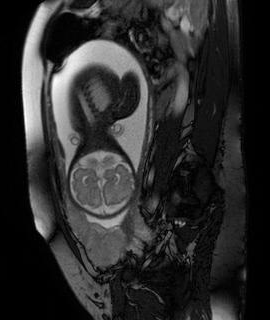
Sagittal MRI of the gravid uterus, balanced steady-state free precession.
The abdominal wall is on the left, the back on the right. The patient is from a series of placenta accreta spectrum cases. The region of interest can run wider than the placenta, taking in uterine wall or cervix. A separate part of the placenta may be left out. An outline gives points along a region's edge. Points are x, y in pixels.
Measurements: The placenta accreta region of interest takes up about 3% of the picture's area.
Position of the placenta accreta region of interest: outline (66, 187) (66, 194) (82, 216) (104, 228) (119, 227) (135, 205) (147, 232) (137, 250) (124, 249) (99, 265) (89, 255) (70, 223) (65, 200).